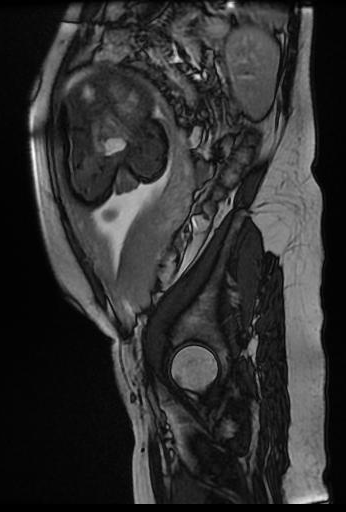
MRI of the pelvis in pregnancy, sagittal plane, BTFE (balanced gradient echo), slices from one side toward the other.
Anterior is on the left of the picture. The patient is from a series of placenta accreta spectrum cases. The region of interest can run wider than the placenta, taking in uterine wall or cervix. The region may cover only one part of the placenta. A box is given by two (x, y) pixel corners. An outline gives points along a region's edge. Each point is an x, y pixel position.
Image 1: placenta accreta region of interest, outline (55, 152) (65, 197) (86, 213) (100, 236) (106, 247) (115, 281) (123, 245) (135, 219) (146, 204) (191, 197) (187, 210) (159, 263) (150, 298) (139, 307) (130, 326) (123, 323) (71, 225) (58, 192) (54, 170).
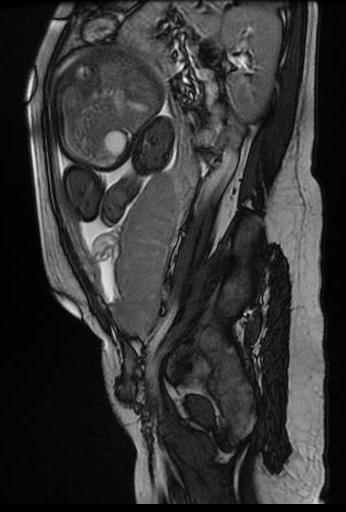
Image 2: region of interest, outline (172, 170) (194, 172) (195, 189) (166, 268) (160, 315) (150, 336) (132, 339) (117, 327) (108, 306) (121, 298) (116, 275) (121, 230) (150, 180).
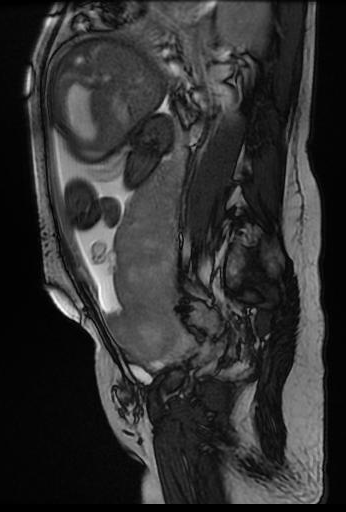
Image 3: region of interest, box (107, 151)-(193, 370).
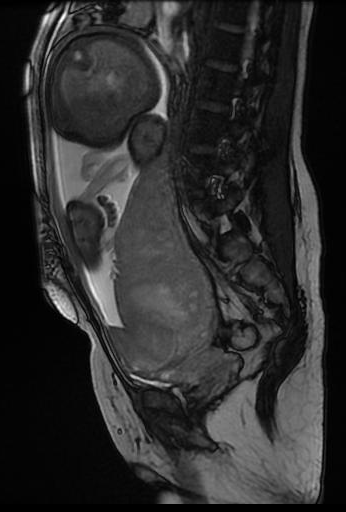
Image 4: region of interest, box (106, 147)-(222, 382).
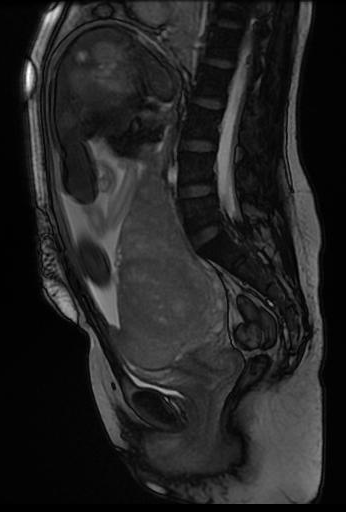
Image 5: region of interest, outline (169, 149) (166, 170) (181, 224) (194, 252) (217, 270) (229, 345) (239, 353) (239, 376) (223, 397) (139, 377) (122, 361) (109, 331) (121, 330) (120, 231) (155, 157).
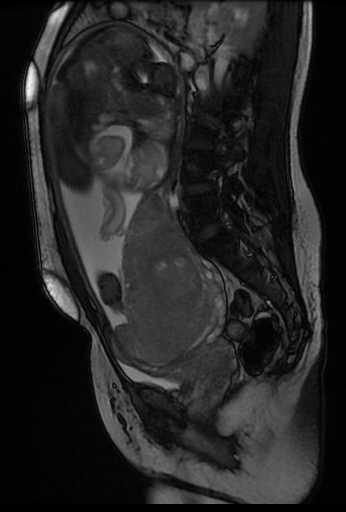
Image 6: region of interest, box (112, 186)-(237, 382).
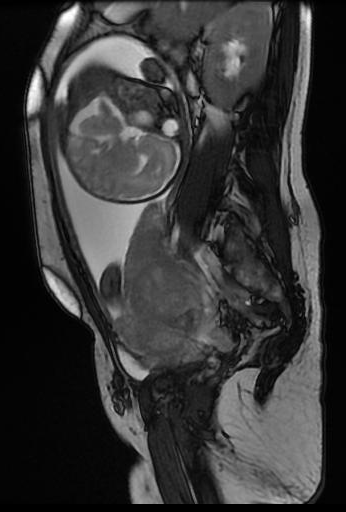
Image 7: region of interest, box (114, 201)-(217, 370).
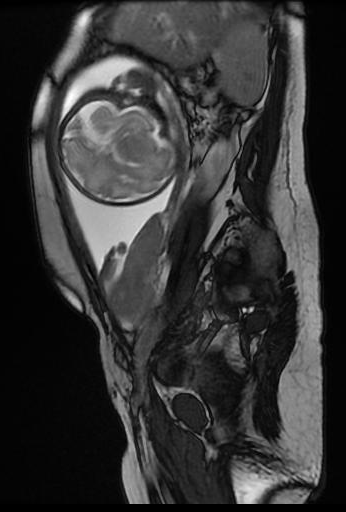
Image 8: region of interest, outline (158, 213) (171, 216) (152, 304) (138, 325) (124, 328) (106, 301) (122, 277) (132, 242).